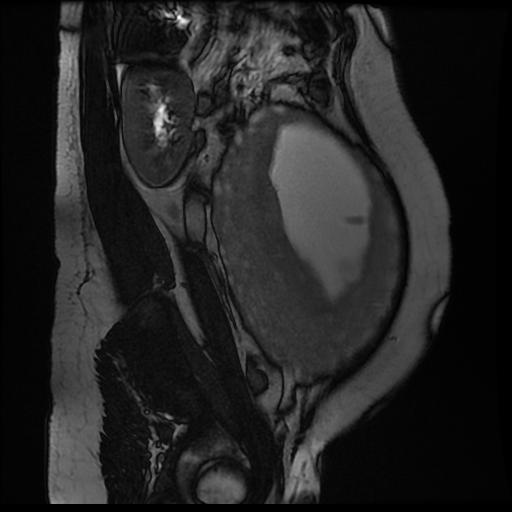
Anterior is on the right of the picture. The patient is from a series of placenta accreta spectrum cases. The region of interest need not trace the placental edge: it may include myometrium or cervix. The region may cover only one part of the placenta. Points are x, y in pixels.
Sagittal MRI of a pregnant patient, BTFE (balanced gradient echo).
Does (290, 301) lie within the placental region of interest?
Yes.
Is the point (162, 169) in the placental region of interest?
No.
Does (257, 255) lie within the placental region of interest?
Yes, it lies within the region.